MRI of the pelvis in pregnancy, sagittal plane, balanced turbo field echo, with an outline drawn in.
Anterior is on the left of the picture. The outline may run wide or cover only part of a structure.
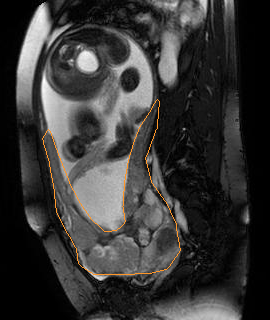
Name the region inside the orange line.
The placenta accreta region of interest. It takes up about 10% of the picture's area.